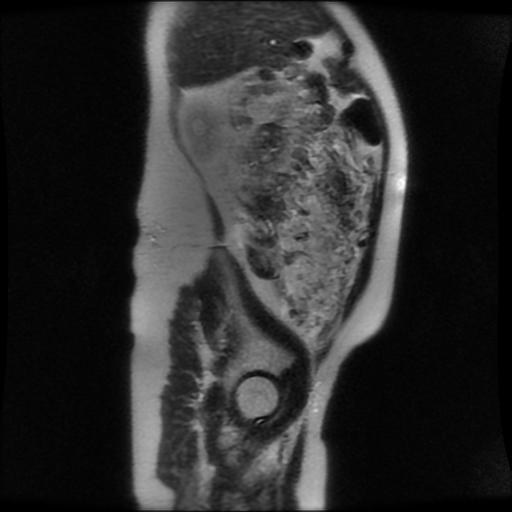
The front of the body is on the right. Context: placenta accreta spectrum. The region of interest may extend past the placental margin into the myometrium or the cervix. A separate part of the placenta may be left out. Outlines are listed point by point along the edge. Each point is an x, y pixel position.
Sagittal MRI of a pregnant patient, single-shot turbo spin echo (ssh-TSE).
Placental region of interest: outline (329, 153) (295, 167) (276, 241) (277, 272) (291, 309) (305, 318) (329, 318) (356, 233) (361, 171).
The region takes up about 4% of the picture's area.